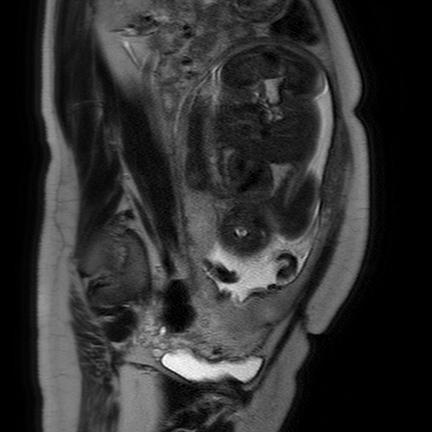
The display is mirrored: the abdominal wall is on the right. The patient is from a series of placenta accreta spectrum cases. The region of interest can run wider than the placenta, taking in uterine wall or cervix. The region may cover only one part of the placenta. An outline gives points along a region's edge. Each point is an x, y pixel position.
MRI of the pelvis in pregnancy, sagittal plane, single-shot fast spin echo.
- From top to bottom the region of interest for placenta accreta covers roughly 40% of the picture.
- It takes up about 4% of the picture's area.
Region of interest for placenta accreta: outline 181,194 194,285 193,303 197,305 194,307 199,319 187,331 186,343 194,354 206,360 253,353 273,319 290,308 318,257 323,234 322,212 301,274 283,289 261,292 237,305 217,290 212,277 199,271 195,261 218,235 208,213.